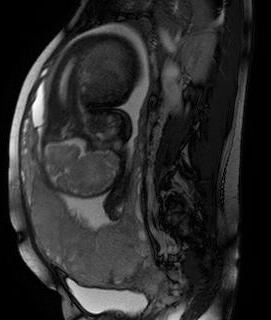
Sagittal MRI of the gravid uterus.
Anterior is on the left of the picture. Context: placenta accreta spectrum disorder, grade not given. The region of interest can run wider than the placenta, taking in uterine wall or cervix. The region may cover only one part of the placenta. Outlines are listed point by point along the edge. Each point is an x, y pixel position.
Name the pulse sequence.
BTFE (balanced gradient echo).
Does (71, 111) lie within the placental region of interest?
No, it is outside.
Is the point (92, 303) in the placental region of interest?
No, it is outside.
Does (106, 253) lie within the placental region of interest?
Yes, it is inside.
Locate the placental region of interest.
Placental region of interest: outline 138,164 144,179 149,246 146,258 133,283 125,288 81,285 49,262 36,245 28,207 31,183 38,174 79,227 95,232 120,221.